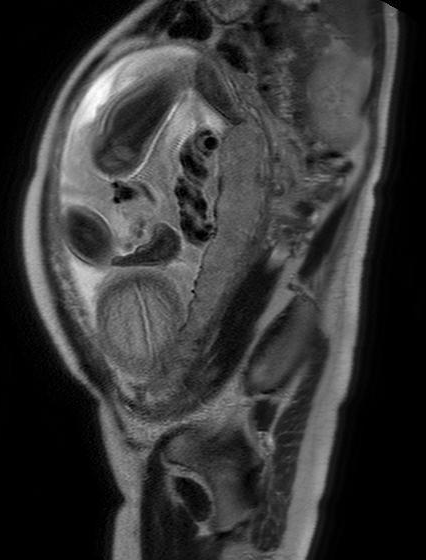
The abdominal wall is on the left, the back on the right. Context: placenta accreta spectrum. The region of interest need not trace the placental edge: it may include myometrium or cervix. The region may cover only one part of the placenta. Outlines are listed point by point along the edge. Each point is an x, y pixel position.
Sagittal MRI of the gravid uterus, single-shot turbo spin echo (ssh-TSE).
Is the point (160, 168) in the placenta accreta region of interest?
No.
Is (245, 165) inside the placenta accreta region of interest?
Yes.
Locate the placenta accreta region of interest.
Placenta accreta region of interest: outline (247, 120) (266, 132) (272, 162) (256, 242) (233, 297) (181, 395) (166, 405) (127, 401) (113, 383) (126, 378) (150, 381) (165, 365) (188, 322) (204, 254) (218, 227) (221, 145) (230, 129).